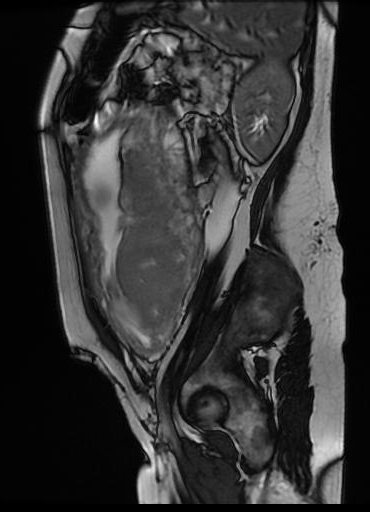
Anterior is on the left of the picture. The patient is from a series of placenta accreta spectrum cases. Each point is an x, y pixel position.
Placental MRI, sagittal, balanced turbo field echo.
Maternal bowel: (110, 34) and (78, 100).
Maternal liver: (284, 48).
Maternal kidney: (253, 147).
Placenta: (154, 155) and (145, 203).
Subcutaneous fat: (307, 199).
Iliopsoas muscle: (208, 322).
Gluteal muscle: (293, 412).
Hip or thigh muscle: (193, 457).